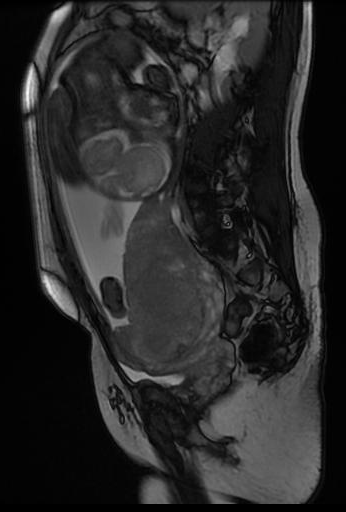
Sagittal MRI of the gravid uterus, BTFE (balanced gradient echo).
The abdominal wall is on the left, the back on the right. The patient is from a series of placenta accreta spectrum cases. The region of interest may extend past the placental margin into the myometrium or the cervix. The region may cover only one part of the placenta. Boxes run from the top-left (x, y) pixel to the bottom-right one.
Measurements: The region of interest for placenta accreta spans about 35% of the picture's height.
Region of interest for placenta accreta: box (108, 186) to (224, 374).